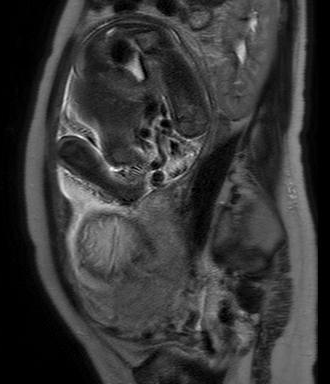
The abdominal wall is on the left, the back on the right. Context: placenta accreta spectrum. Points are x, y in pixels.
Sagittal MRI of the gravid uterus, single-shot turbo spin echo.
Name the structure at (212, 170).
Iliopsoas muscle.
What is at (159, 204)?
Placenta.
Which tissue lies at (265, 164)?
Paraspinal muscle.
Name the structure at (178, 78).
Fetal trunk.
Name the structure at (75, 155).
Fetal limb.